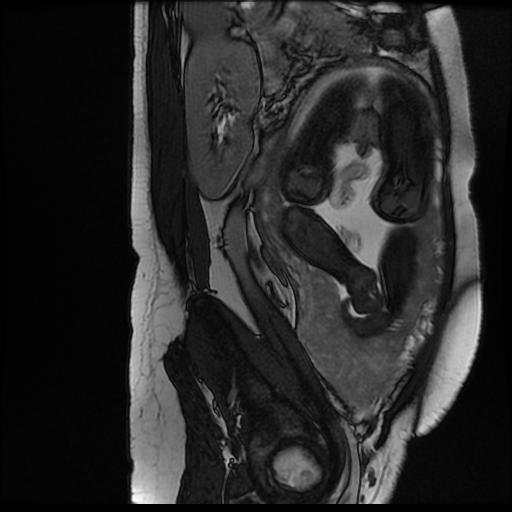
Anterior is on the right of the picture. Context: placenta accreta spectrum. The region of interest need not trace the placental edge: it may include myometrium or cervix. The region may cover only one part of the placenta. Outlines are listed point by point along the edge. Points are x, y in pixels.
MRI of the pelvis in pregnancy, sagittal plane, balanced SSFP.
The placenta accreta region of interest spans about 45% of the picture's height. It takes up about 5% of the picture's area.
Position of the placenta accreta region of interest: outline (267, 173) (264, 223) (277, 256) (293, 277) (295, 326) (304, 344) (349, 403) (369, 408) (384, 403) (423, 343) (438, 296) (443, 257) (439, 178) (420, 229) (415, 279) (405, 311) (386, 332) (366, 337) (349, 332) (336, 281) (307, 269) (288, 249).